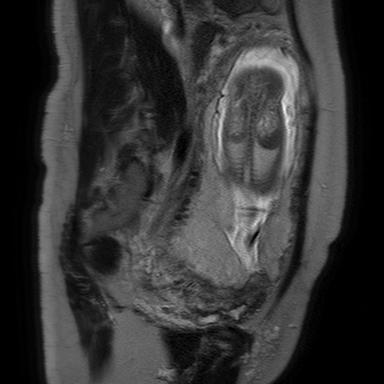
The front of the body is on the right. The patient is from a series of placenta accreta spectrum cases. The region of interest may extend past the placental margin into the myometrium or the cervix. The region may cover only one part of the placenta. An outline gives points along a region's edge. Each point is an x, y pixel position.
MRI of the pelvis in pregnancy, sagittal plane, single-shot turbo spin echo (ssh-TSE).
Position of the placenta accreta region of interest: outline (215, 94) (201, 108) (180, 195) (145, 275) (159, 306) (187, 315) (225, 311) (242, 303) (258, 309) (292, 251) (297, 224) (302, 157) (263, 232) (260, 270) (249, 273) (233, 253) (228, 242) (232, 191) (212, 158) (209, 141).
Measurements: The region spans about 60% of the picture's height. It takes up about 10% of the picture's area.